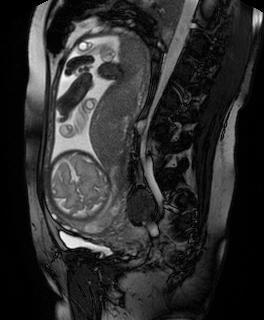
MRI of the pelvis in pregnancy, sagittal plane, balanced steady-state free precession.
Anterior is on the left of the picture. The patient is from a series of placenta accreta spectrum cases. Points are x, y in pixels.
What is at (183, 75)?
Maternal vertebral body.
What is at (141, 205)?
Rectum or sigmoid colon.
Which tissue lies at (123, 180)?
Placenta.
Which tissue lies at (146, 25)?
Maternal bowel.